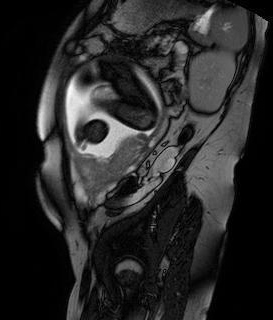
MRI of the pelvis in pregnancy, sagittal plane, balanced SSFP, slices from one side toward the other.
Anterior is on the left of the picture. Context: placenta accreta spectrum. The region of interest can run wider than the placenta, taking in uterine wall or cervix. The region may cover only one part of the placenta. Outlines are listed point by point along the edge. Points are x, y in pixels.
Image 1: placental region of interest, outline 130,136 146,139 147,155 136,168 117,180 98,207 94,209 83,205 75,198 73,189 71,160 74,152 97,160 108,160 122,141.
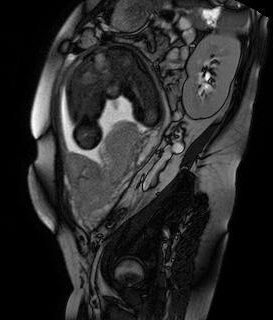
Image 2: region of interest, outline 126,121 132,121 144,133 157,130 161,137 148,159 95,227 86,229 75,217 67,199 64,185 65,157 71,154 82,156 102,167 100,153 107,136 121,122.
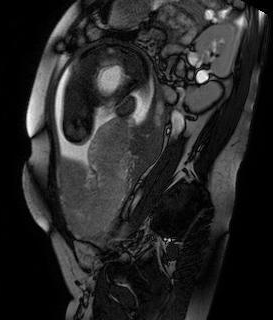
Image 3: region of interest, outline 148,118 155,118 160,125 162,141 154,162 135,182 102,244 76,237 67,227 61,209 56,176 59,161 66,157 83,162 83,181 93,186 97,177 88,152 98,130 115,120 132,119 138,124.
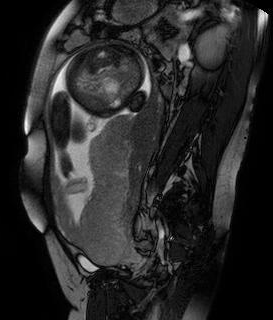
Image 4: region of interest, outline 155,113 161,114 160,132 146,164 133,221 132,242 139,267 105,267 70,243 57,227 50,202 51,172 58,177 73,223 80,229 81,213 94,190 92,139 115,117.
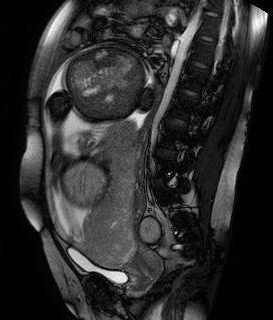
Image 5: region of interest, outline 125,120 137,129 151,121 143,165 145,203 137,230 139,239 162,258 156,277 150,281 134,280 127,272 98,265 72,244 82,242 87,214 108,192 112,174 101,150 102,140 110,126.
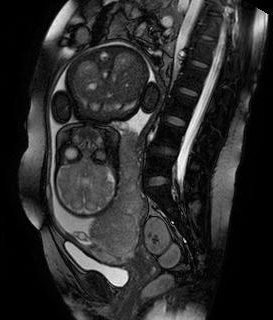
Image 6: region of interest, outline 129,133 145,136 138,180 148,204 142,247 161,269 140,282 131,277 127,267 105,263 82,247 92,244 91,227 117,199 121,189 121,144.
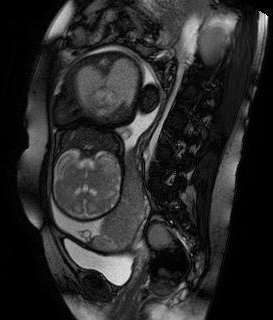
Image 7: region of interest, outline 132,148 142,148 142,175 150,206 142,238 145,243 135,253 94,252 89,240 101,234 105,218 122,198.
The region is largest on image 4.